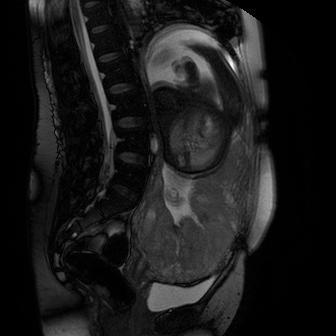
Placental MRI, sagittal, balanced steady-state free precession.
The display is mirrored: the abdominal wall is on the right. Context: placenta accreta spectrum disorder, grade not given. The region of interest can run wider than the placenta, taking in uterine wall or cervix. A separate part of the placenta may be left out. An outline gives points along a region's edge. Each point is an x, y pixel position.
Measurements: The placenta accreta region of interest spans about 50% of the picture's height. It fills about 9% of the picture.
Placenta accreta region of interest: outline 247,118 242,137 224,168 200,180 192,191 202,213 202,227 184,219 181,226 172,224 162,200 156,161 131,218 130,250 123,267 132,281 191,284 205,280 232,247 245,217 250,181 252,142.